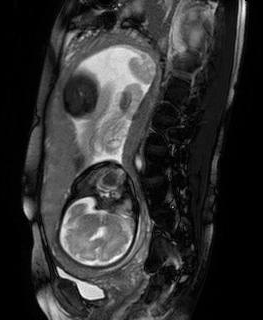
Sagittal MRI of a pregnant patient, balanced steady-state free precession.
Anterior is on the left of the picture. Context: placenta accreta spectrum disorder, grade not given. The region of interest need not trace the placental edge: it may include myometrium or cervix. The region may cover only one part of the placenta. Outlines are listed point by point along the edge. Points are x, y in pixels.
Placental region of interest: outline 72,65 61,90 61,108 71,124 75,144 75,171 60,205 54,241 70,262 84,268 114,270 137,258 144,281 139,290 122,303 111,297 105,288 67,273 54,258 44,229 41,199 46,145 45,108 55,82.
At its thickest the region measures about 15% of its long extent.